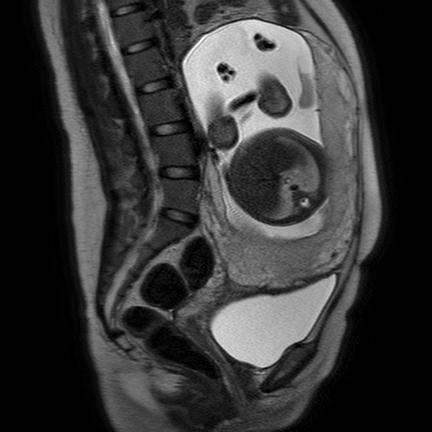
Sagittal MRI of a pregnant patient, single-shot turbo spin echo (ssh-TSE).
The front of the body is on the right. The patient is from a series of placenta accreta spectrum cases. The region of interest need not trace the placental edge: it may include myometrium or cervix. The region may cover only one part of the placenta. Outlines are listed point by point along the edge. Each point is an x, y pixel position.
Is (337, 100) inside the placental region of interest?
Yes.
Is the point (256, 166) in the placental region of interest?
No, it lies outside the region.
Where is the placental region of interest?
Placental region of interest: outline (308, 36) (332, 175) (329, 224) (312, 237) (287, 241) (244, 233) (231, 229) (204, 194) (202, 230) (215, 255) (215, 273) (203, 294) (206, 303) (235, 291) (305, 281) (345, 258) (359, 199) (355, 95) (333, 47).